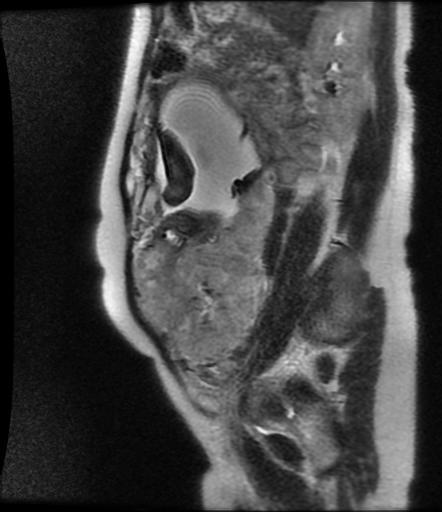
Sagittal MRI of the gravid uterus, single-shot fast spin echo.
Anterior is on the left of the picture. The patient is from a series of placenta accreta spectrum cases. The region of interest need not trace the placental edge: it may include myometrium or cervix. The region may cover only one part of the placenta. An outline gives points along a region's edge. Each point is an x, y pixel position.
Position of the region of interest for placenta accreta: outline 273,171 261,257 269,292 249,347 233,376 194,372 168,355 140,319 130,262 155,239 172,252 212,243 238,216 240,195.
- The region is at most about 55% as thick as it is long.
- From top to bottom the region covers roughly 40% of the picture.